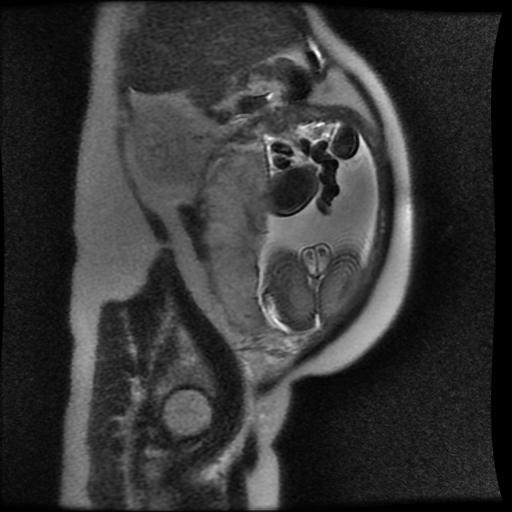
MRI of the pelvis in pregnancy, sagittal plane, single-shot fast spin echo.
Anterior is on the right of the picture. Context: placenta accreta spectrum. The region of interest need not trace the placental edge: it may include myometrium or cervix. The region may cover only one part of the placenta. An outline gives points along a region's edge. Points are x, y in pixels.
At its thickest the placenta accreta region of interest measures about 30% of its long extent. From top to bottom the region covers roughly 45% of the picture.
Position of the placenta accreta region of interest: outline (246, 128) (210, 158) (203, 175) (201, 210) (215, 305) (233, 335) (252, 348) (291, 354) (313, 339) (268, 328) (252, 301) (268, 161) (260, 137).